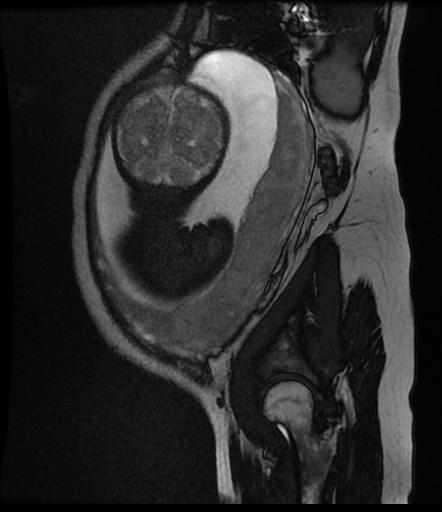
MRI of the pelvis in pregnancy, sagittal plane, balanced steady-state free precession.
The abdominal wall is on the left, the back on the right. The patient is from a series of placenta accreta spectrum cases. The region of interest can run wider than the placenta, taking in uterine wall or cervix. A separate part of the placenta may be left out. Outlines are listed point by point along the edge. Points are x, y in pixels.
- The placental region of interest fills about 7% of the picture.
Position of the placental region of interest: outline 279,70 302,97 313,127 315,166 301,208 260,302 222,349 196,363 165,353 144,343 116,318 94,266 92,238 106,270 131,302 150,309 175,310 209,291 233,257 243,217 278,140 280,97 275,78.